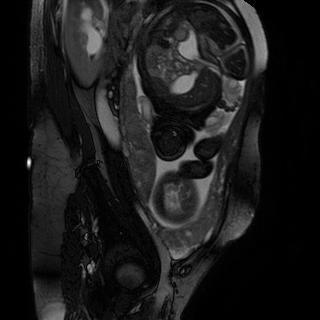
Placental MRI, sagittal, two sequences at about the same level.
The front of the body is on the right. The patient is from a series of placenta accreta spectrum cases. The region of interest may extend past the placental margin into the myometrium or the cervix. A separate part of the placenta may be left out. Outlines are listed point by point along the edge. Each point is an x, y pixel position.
Image 1, balanced steady-state free precession: placenta accreta region of interest, outline 129,64 122,78 120,96 122,153 127,159 139,200 170,253 174,258 186,257 208,240 214,229 222,200 222,174 218,166 209,196 196,222 186,228 171,231 156,221 148,211 146,201 154,179 155,158 137,110 134,79.
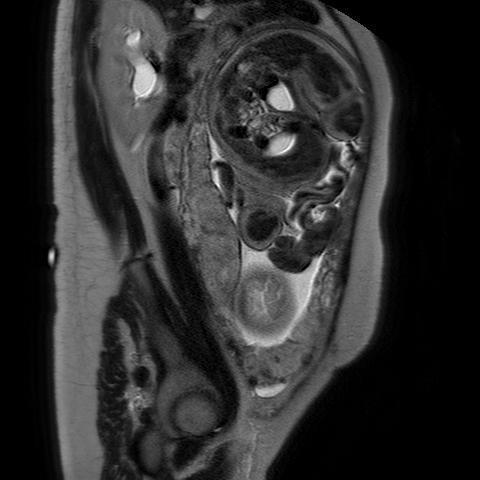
Image 2, single-shot TSE: region of interest, outline 195,110 184,136 179,204 214,314 245,374 255,385 273,383 290,376 305,362 317,339 329,311 328,257 301,322 290,336 270,348 253,348 230,307 241,272 237,232 210,186 204,132.